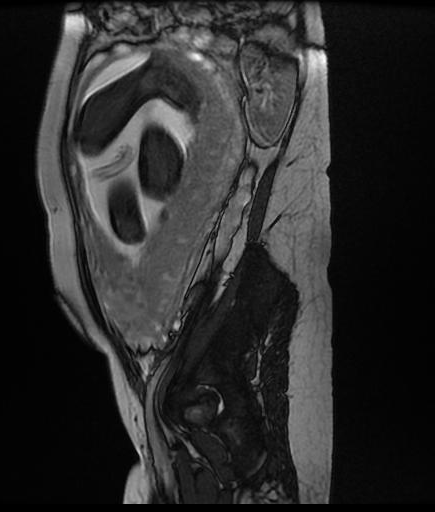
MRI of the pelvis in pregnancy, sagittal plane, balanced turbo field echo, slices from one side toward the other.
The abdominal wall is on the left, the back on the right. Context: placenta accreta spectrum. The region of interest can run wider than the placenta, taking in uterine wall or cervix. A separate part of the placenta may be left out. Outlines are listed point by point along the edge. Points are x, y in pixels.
Image 1: placenta accreta region of interest, outline (171, 47) (191, 47) (213, 59) (228, 75) (243, 115) (245, 147) (193, 273) (175, 334) (162, 349) (153, 345) (140, 352) (138, 348) (136, 355) (108, 318) (95, 286) (83, 242) (81, 213) (105, 243) (137, 270) (186, 177) (205, 104) (201, 86) (173, 56).
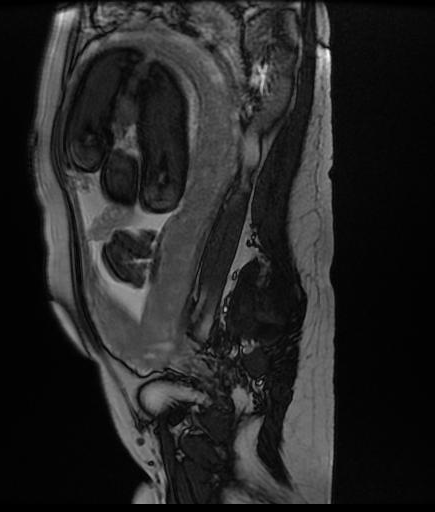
Image 2: region of interest, outline (149, 27) (198, 37) (219, 60) (231, 81) (240, 132) (240, 165) (203, 246) (177, 350) (160, 370) (142, 375) (108, 352) (97, 335) (84, 287) (84, 267) (86, 257) (93, 281) (139, 327) (166, 255) (166, 237) (185, 208) (195, 174) (197, 84) (173, 60) (116, 36) (125, 30).
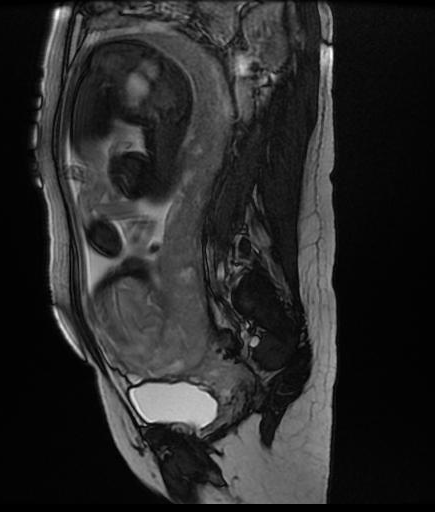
Image 3: region of interest, outline (169, 35) (189, 39) (210, 52) (226, 73) (235, 114) (225, 158) (213, 184) (203, 240) (212, 325) (207, 348) (188, 372) (149, 378) (137, 374) (168, 335) (169, 307) (160, 258) (168, 242) (169, 224) (184, 205) (200, 98) (194, 73) (141, 37).
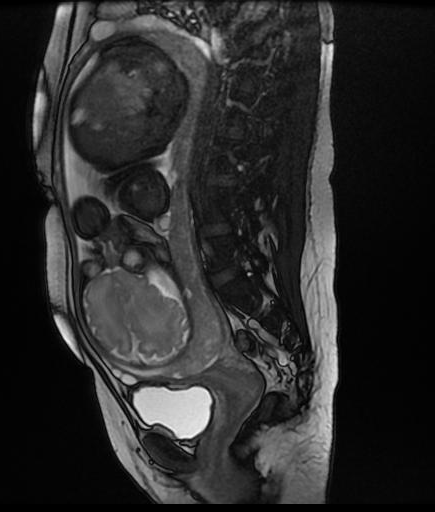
Image 4: region of interest, outline (148, 32) (185, 38) (207, 63) (187, 191) (211, 293) (227, 318) (233, 344) (254, 363) (263, 380) (260, 400) (242, 409) (225, 393) (206, 384) (158, 381) (190, 351) (195, 335) (191, 303) (170, 245) (169, 226) (170, 201) (179, 178) (172, 157) (174, 141) (187, 118) (193, 88) (174, 56).
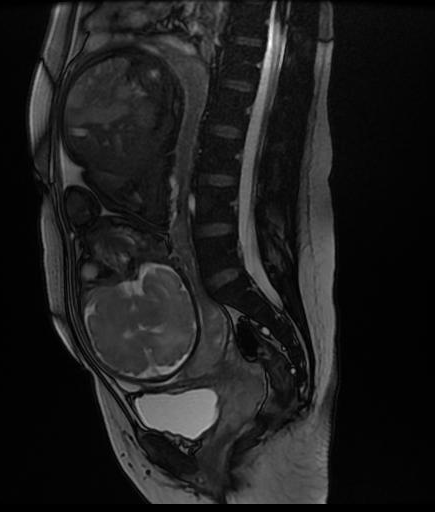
Image 5: region of interest, outline (153, 41) (176, 47) (197, 57) (207, 66) (208, 96) (198, 122) (185, 219) (199, 281) (204, 292) (222, 308) (227, 317) (227, 340) (220, 368) (212, 378) (200, 382) (176, 383) (192, 361) (203, 333) (199, 294) (180, 255) (173, 229) (179, 214) (178, 169) (187, 118) (186, 85) (178, 69).
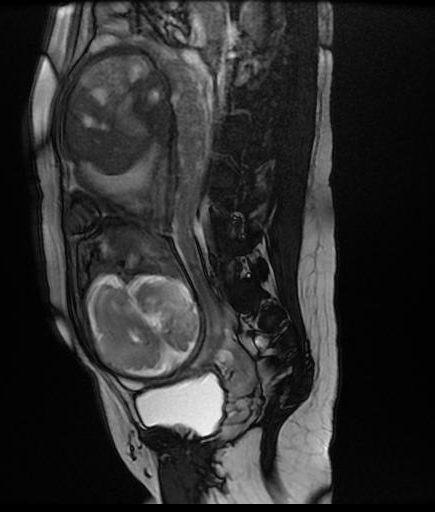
Image 6: region of interest, outline (132, 38) (159, 43) (185, 61) (200, 82) (207, 113) (205, 155) (192, 228) (207, 282) (219, 306) (223, 329) (217, 354) (209, 363) (191, 369) (204, 348) (208, 332) (202, 295) (183, 252) (175, 224) (180, 181) (181, 121) (174, 99) (172, 77) (148, 49).
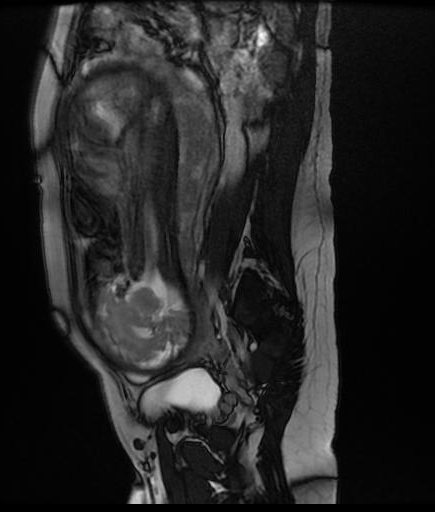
Image 7: region of interest, outline (163, 66) (175, 68) (205, 101) (220, 147) (219, 169) (204, 215) (204, 237) (197, 258) (197, 276) (210, 310) (215, 344) (207, 357) (190, 360) (189, 347) (199, 328) (178, 231) (179, 114) (159, 73).